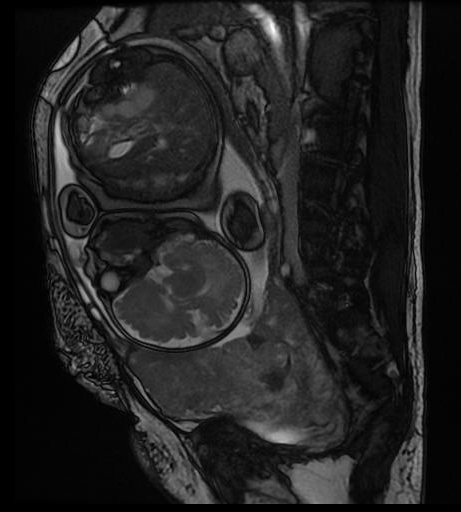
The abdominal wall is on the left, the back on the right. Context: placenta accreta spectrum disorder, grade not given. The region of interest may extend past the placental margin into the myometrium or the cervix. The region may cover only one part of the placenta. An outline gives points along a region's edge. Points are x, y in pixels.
Sagittal MRI of a pregnant patient, balanced SSFP.
Position of the placenta accreta region of interest: outline (276, 281) (300, 306) (334, 377) (331, 419) (312, 430) (241, 419) (170, 420) (131, 374) (115, 340) (173, 354) (217, 348) (254, 330).
Measurements: From top to bottom the region covers roughly 30% of the picture.